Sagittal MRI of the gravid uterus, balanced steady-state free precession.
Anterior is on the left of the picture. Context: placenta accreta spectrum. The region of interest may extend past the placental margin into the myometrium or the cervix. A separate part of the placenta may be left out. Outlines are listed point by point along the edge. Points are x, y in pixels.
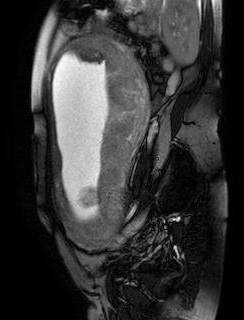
From top to bottom the region of interest for placenta accreta covers roughly 65% of the picture.
{"region of interest for placenta accreta": "outline (87, 33) (119, 41) (142, 65) (148, 83) (150, 119) (128, 181) (123, 222) (102, 247) (79, 244) (68, 233) (73, 224) (90, 222) (98, 216) (101, 151) (109, 117) (108, 61) (98, 50) (74, 44) (77, 36)"}